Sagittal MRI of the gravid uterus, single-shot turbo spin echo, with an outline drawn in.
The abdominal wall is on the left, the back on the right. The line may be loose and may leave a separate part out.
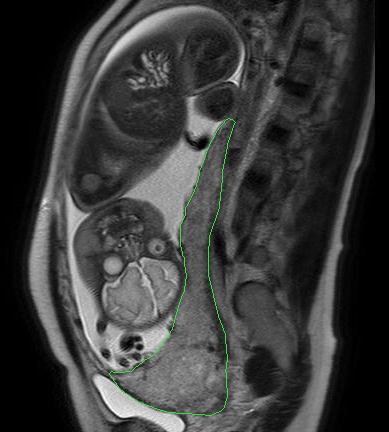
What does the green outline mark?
The placenta accreta region of interest. At its thickest the region measures about 25% of its long extent.